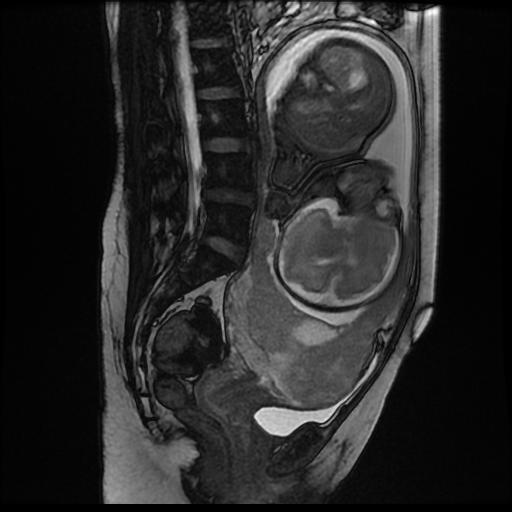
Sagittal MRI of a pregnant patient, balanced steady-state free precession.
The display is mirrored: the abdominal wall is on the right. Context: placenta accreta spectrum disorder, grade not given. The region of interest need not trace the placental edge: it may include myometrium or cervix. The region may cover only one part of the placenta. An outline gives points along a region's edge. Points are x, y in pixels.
Position of the placental region of interest: outline 257,214 254,241 225,287 225,354 200,377 197,393 214,413 232,419 266,406 330,406 346,396 371,356 377,326 398,300 407,263 407,239 401,271 385,299 354,322 325,328 295,311 275,287 267,268 270,222.
The region fills about 7% of the picture.